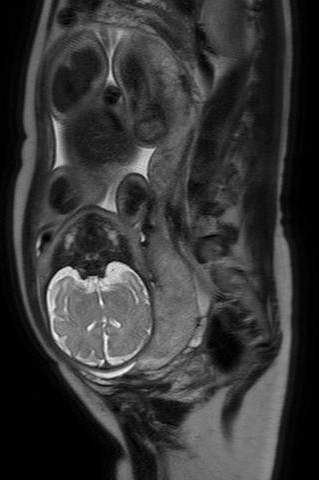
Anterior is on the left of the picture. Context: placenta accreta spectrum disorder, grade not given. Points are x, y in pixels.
MRI of the pelvis in pregnancy, sagittal plane, single-shot fast spin echo.
Fetal limb: (86, 65).
Fetal trunk: (98, 136).
Fetal brain: (117, 274) and (66, 280).
Placenta: (169, 325).
Rectum or sigmoid colon: (226, 348).